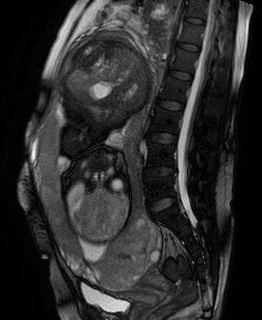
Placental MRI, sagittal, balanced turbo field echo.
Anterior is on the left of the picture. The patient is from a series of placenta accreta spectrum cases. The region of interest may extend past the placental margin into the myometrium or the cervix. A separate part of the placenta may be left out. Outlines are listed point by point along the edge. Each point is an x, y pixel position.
- The placenta accreta region of interest takes up about 12% of the picture's area.
- From top to bottom the region covers roughly 65% of the picture.
Position of the placenta accreta region of interest: outline (52, 99) (55, 101) (57, 119) (57, 176) (60, 198) (67, 225) (76, 237) (83, 256) (91, 261) (97, 261) (109, 252) (130, 220) (133, 193) (124, 151) (123, 130) (145, 108) (149, 108) (139, 140) (143, 160) (141, 188) (147, 214) (162, 232) (161, 253) (156, 268) (172, 286) (170, 293) (161, 302) (146, 304) (97, 288) (72, 273) (61, 255) (43, 207) (29, 151) (30, 142).